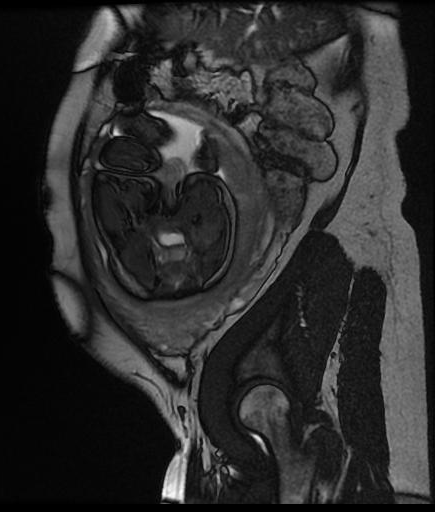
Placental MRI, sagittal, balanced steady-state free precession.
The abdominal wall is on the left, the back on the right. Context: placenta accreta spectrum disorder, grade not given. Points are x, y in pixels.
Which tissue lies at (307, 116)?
Maternal bowel.
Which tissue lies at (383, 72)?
Subcutaneous fat.
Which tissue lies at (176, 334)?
Placenta.
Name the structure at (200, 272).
Fetal trunk.